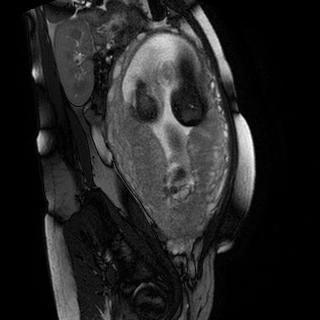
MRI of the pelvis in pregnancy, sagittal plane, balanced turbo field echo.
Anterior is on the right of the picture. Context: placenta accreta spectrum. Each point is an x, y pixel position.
Amniotic fluid: (162, 49).
Placenta: (163, 213).
Iliopsoas muscle: (155, 261).
Gluteal muscle: (89, 298).